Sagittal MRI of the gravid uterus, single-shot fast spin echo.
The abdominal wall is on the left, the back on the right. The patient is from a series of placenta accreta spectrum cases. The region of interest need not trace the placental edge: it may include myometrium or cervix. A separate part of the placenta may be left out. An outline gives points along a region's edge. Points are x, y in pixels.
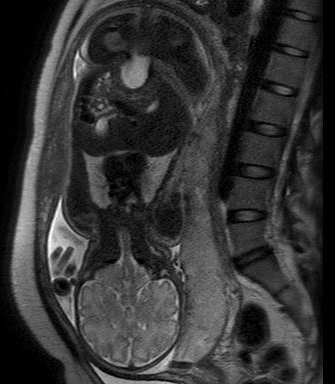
Position of the placental region of interest: outline 228,99 217,211 240,293 233,343 247,378 216,380 169,368 187,325 183,247 192,203 185,178 187,161.
At its thickest the region measures about 20% of its long extent. From top to bottom the region covers roughly 75% of the picture.